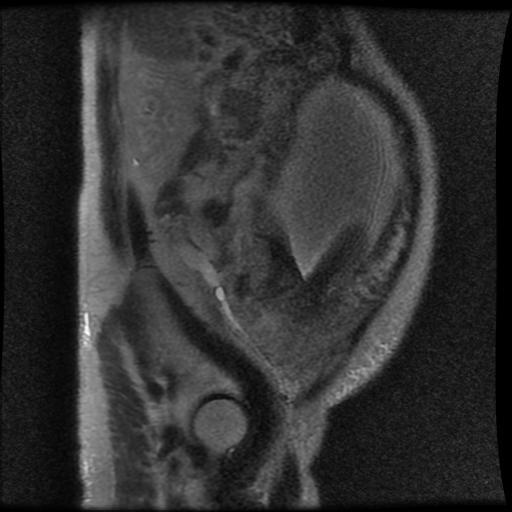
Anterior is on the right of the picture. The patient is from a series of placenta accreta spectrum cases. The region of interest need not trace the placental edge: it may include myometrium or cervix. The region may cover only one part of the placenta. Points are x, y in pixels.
MRI of the pelvis in pregnancy, sagittal plane.
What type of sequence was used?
Single-shot turbo spin echo.
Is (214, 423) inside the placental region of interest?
No, it is outside.
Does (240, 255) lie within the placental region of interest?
Yes.